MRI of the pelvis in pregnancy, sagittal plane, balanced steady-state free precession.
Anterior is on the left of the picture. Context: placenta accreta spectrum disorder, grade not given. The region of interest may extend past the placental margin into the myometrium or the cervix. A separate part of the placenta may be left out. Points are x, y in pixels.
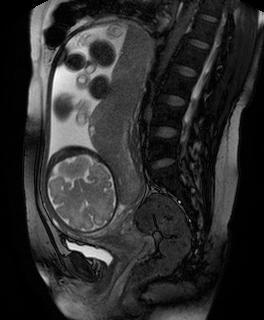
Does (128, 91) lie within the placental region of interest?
Yes, it is inside.
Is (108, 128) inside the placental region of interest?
Yes, it lies within the region.